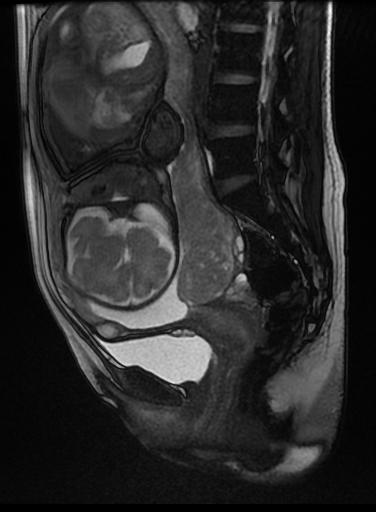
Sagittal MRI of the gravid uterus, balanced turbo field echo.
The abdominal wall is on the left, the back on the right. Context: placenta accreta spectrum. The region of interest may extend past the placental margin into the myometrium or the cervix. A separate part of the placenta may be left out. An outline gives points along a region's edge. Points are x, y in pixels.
{"placenta accreta region of interest": "outline 161,5 182,27 189,44 197,136 219,206 236,223 231,242 234,267 230,285 220,298 255,306 257,312 254,344 243,358 223,356 194,325 187,304 179,297 183,240 172,175 189,138 185,121 168,99 171,53 149,17 147,7"}
The region takes up about 7% of the picture's area. From top to bottom the region covers roughly 70% of the picture.